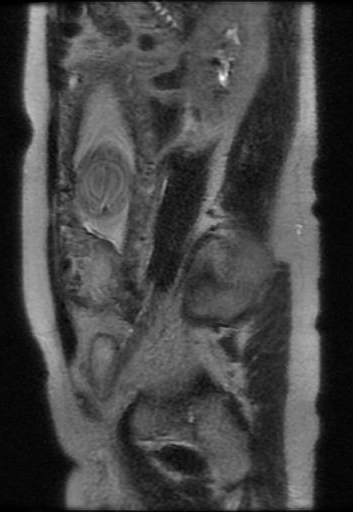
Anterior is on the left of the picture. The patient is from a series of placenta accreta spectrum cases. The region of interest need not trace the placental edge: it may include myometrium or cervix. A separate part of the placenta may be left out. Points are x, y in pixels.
Sagittal MRI of the gravid uterus.
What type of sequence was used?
Single-shot fast spin echo.
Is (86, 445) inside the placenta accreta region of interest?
No, it lies outside the region.
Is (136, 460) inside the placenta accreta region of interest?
No, it lies outside the region.
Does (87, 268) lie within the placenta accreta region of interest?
Yes.